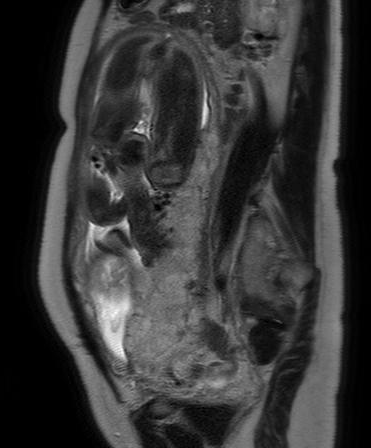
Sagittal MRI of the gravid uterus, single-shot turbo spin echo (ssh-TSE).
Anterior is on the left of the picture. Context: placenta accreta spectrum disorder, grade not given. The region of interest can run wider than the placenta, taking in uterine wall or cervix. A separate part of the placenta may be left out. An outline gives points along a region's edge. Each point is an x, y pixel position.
The region of interest for placenta accreta fills about 7% of the picture. It spans about 55% of the picture's height.
{"region of interest for placenta accreta": "outline 209,126 219,141 209,192 197,370 180,382 152,380 123,351 136,273 175,249 170,211 191,179"}